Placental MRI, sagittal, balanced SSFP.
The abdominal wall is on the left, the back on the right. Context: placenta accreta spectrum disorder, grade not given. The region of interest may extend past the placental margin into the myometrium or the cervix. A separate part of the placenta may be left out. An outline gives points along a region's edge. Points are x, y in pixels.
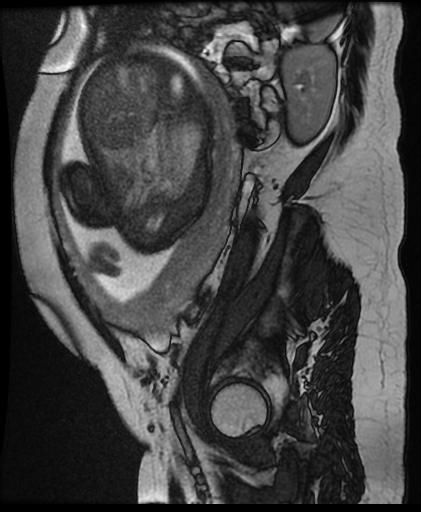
- From top to bottom the region of interest for placenta accreta covers roughly 50% of the picture.
- It fills about 5% of the picture.
Position of the region of interest for placenta accreta: outline 202,64 224,94 232,124 237,182 231,213 219,252 193,291 179,320 166,331 132,332 111,322 97,310 71,267 56,202 62,204 69,234 83,263 112,300 124,304 151,283 170,259 181,237 202,219 211,189 216,120 213,100 204,83.